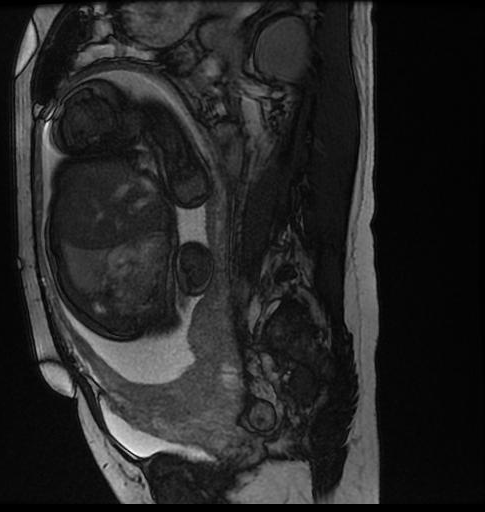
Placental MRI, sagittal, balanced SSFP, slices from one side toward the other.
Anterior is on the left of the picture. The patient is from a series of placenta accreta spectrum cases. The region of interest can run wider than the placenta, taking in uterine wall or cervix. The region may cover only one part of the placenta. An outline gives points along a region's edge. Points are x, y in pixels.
Image 1: placental region of interest, outline 230,282 246,397 226,433 212,444 195,445 168,442 126,423 80,368 66,342 68,328 124,381 178,382 199,365 189,332 194,310.
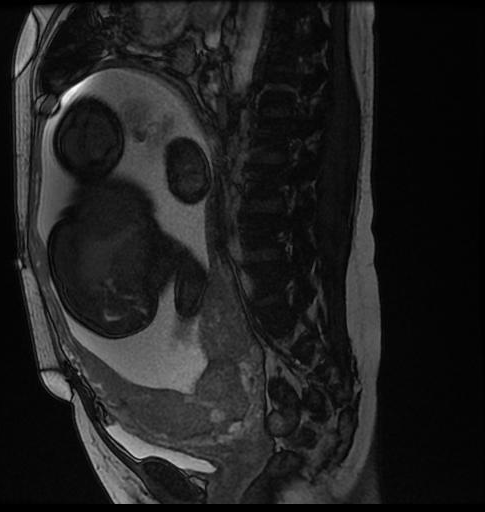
Image 2: region of interest, outline 30,230 70,338 123,380 186,397 197,392 209,361 201,319 210,260 220,251 229,258 264,357 265,421 273,443 257,470 234,470 146,441 98,402 60,347 31,255.
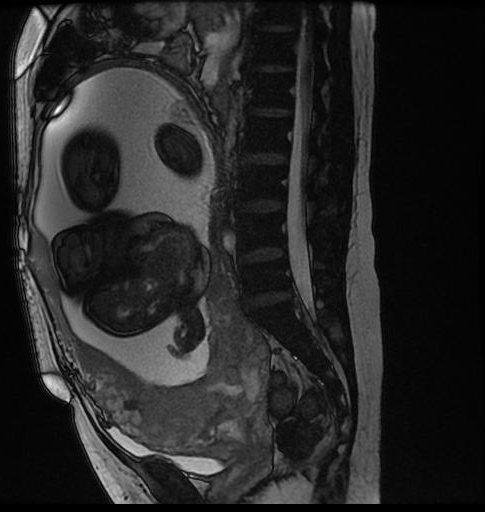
Image 3: region of interest, outline 30,229 44,237 66,324 89,346 161,387 205,376 212,359 211,242 224,250 239,302 269,348 273,443 266,472 151,449 100,412 71,369 35,284 27,257.
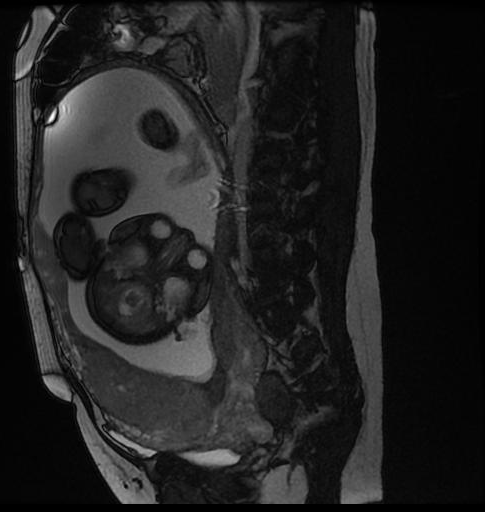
Image 4: region of interest, outline 226,211 233,245 228,264 267,347 253,393 269,433 263,443 239,454 228,448 166,452 148,447 117,430 102,415 68,364 36,269 37,231 39,226 57,257 68,307 84,338 140,373 201,386 211,381 218,361 212,335 212,294 217,234.
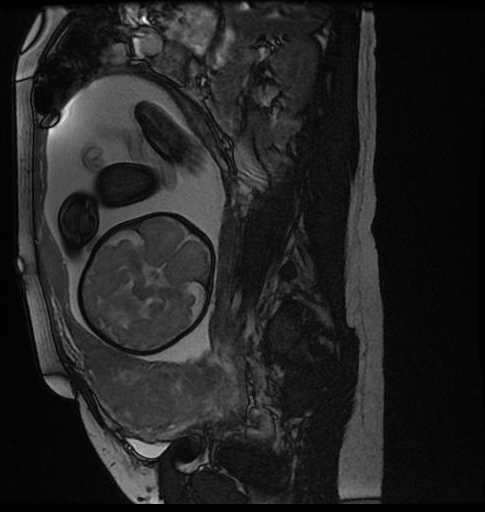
Image 5: region of interest, outline 43,223 61,252 69,310 110,350 183,368 219,344 241,349 248,400 238,427 195,426 173,441 123,436 66,359 40,251.
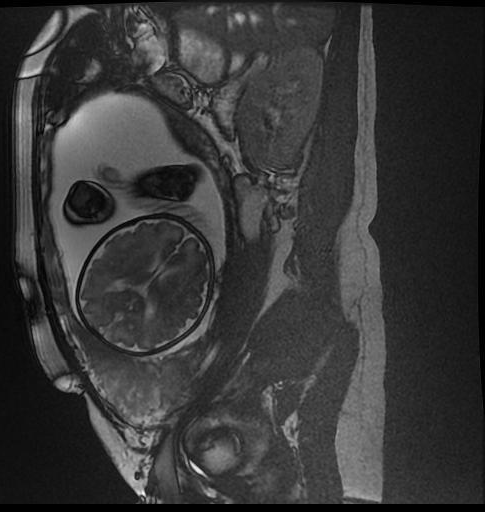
Image 6: region of interest, outline 47,222 76,322 100,343 141,359 159,360 200,342 189,393 174,419 152,429 129,426 97,395 83,374 51,298 39,242 40,226.
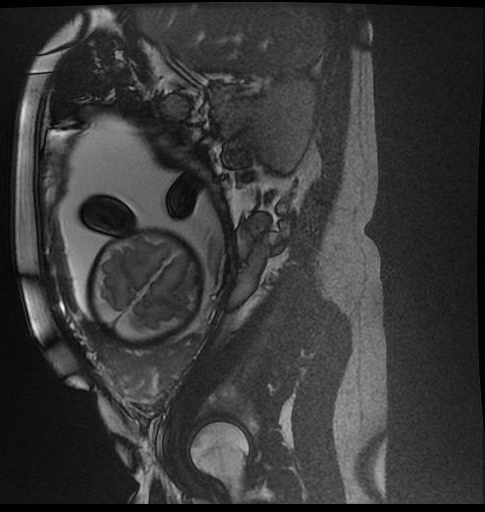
Image 7: region of interest, outline 81,312 95,333 120,352 148,356 180,343 191,333 203,335 186,370 154,416 136,417 126,410 90,369 67,325 67,317.